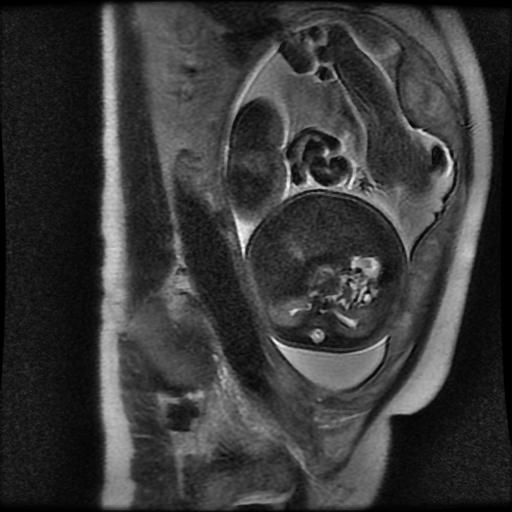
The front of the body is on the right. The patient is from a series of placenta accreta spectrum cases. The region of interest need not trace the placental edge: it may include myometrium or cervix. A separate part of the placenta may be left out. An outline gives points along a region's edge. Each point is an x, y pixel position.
Sagittal MRI of a pregnant patient, single-shot fast spin echo.
- From top to bottom the placental region of interest covers roughly 75% of the picture.
- It takes up about 4% of the picture's area.
Position of the placental region of interest: outline 409,34 397,81 407,124 434,134 455,152 458,183 434,228 417,245 405,326 389,341 384,367 358,389 322,400 331,411 349,413 365,407 389,387 411,349 459,213 465,161 458,102 425,47.